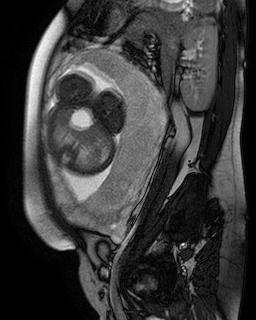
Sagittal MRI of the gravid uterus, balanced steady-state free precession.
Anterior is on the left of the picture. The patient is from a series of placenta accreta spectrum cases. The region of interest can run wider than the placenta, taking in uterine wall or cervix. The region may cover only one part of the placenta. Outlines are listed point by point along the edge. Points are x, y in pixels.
The placenta accreta region of interest is at most about 25% as thick as it is long. From top to bottom the region covers roughly 55% of the picture.
Placenta accreta region of interest: outline (83, 48) (108, 48) (137, 65) (161, 89) (168, 120) (158, 160) (140, 201) (119, 222) (93, 229) (63, 215) (85, 204) (105, 184) (119, 148) (128, 106) (121, 87) (109, 73) (88, 62) (72, 64).